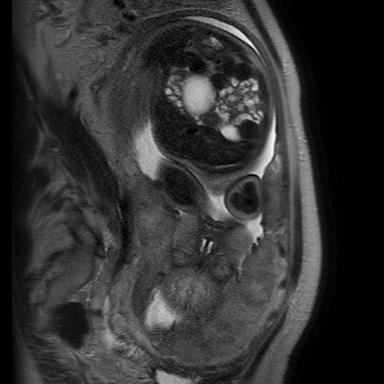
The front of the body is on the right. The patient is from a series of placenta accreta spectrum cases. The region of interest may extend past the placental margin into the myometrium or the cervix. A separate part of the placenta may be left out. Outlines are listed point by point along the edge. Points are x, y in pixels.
Sagittal MRI of the gravid uterus, single-shot turbo spin echo (ssh-TSE).
The region of interest for placenta accreta takes up about 10% of the picture's area. From top to bottom the region covers roughly 50% of the picture.
{"region of interest for placenta accreta": "outline 133,176 136,208 127,255 111,291 112,328 162,372 209,375 241,368 284,306 288,230 264,239 210,321 148,333 142,311 162,275 176,221 155,190"}